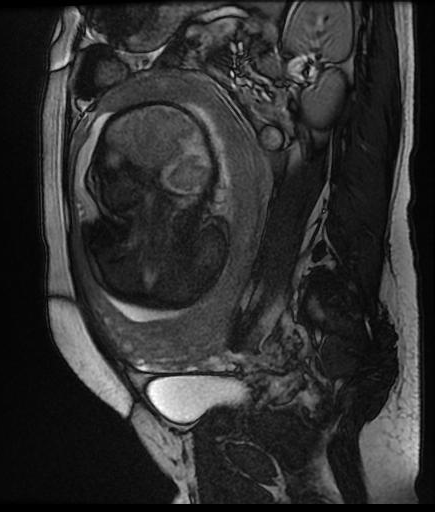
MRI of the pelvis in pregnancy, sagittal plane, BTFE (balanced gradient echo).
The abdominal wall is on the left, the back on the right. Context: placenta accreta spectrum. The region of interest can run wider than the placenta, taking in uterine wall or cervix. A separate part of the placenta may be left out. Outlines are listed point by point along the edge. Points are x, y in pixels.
Measurements: From top to bottom the placenta accreta region of interest covers roughly 60% of the picture. It takes up about 7% of the picture's area.
Position of the placenta accreta region of interest: outline 151,69 186,70 206,75 222,86 257,132 274,179 244,288 211,365 196,373 140,370 110,342 130,324 175,318 196,309 220,287 236,232 221,128 204,106 159,99 96,110 96,102 106,90.